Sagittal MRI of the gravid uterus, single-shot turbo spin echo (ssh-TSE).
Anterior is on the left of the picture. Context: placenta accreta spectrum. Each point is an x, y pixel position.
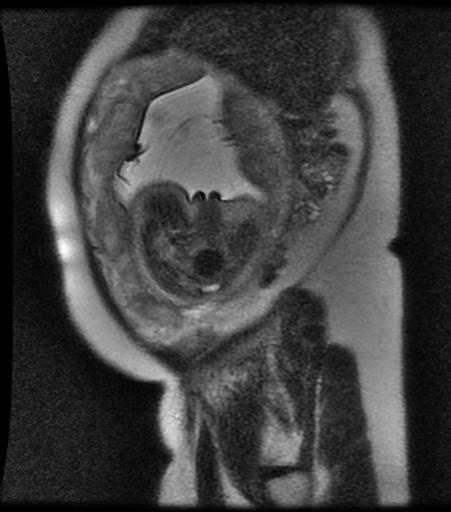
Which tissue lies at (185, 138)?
Amniotic fluid.
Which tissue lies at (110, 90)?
Placenta.
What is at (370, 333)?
Subcutaneous fat.
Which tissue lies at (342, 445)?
Gluteal muscle.
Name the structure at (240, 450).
Hip or thigh muscle.